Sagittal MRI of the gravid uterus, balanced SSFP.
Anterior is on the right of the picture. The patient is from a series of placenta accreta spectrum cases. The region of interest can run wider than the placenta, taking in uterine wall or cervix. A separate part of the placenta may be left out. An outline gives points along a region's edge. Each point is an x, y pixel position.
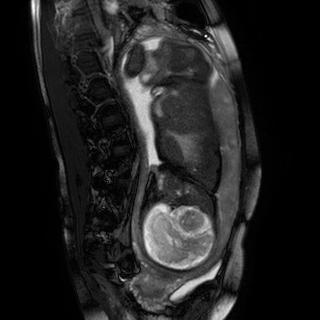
Position of the region of interest for placenta accreta: outline 221,76 212,92 223,158 223,176 218,194 218,241 212,257 191,272 170,273 145,261 144,269 134,277 131,287 138,296 148,300 160,300 168,296 176,286 203,274 219,256 231,232 239,196 240,137 236,100 232,89.
The region fills about 5% of the picture. It is at most about 15% as thick as it is long.